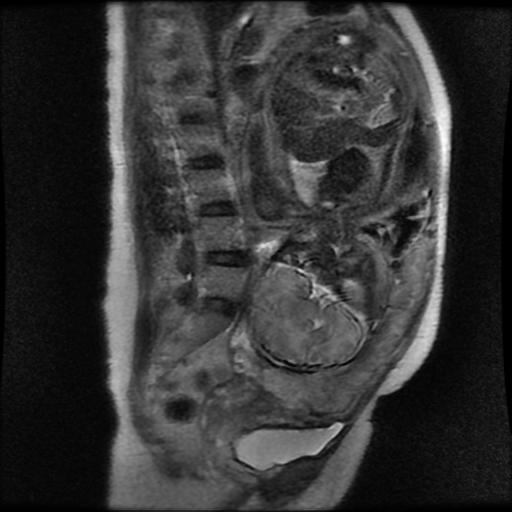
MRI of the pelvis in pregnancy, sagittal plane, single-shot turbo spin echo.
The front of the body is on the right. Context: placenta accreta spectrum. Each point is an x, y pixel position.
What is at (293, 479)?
Pubic bone.
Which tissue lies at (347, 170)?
Fetal limb.
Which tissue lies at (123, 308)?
Subcutaneous fat.
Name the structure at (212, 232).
Maternal vertebral body.
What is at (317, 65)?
Fetal trunk.